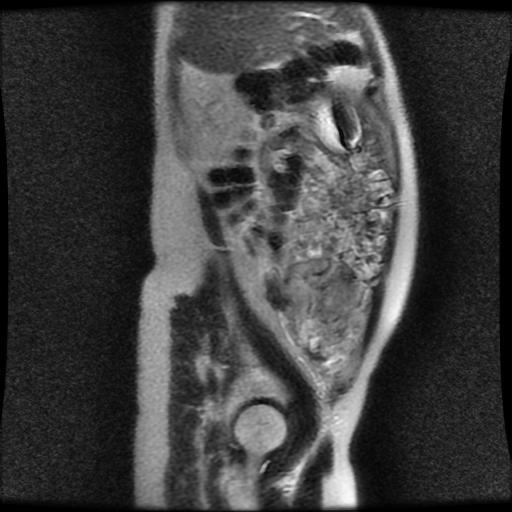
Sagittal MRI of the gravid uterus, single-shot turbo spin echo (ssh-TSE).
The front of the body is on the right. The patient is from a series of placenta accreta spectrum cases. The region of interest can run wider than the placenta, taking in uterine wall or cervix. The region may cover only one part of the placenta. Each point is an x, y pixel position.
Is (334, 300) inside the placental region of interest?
Yes, it is inside.
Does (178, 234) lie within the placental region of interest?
No, it lies outside the region.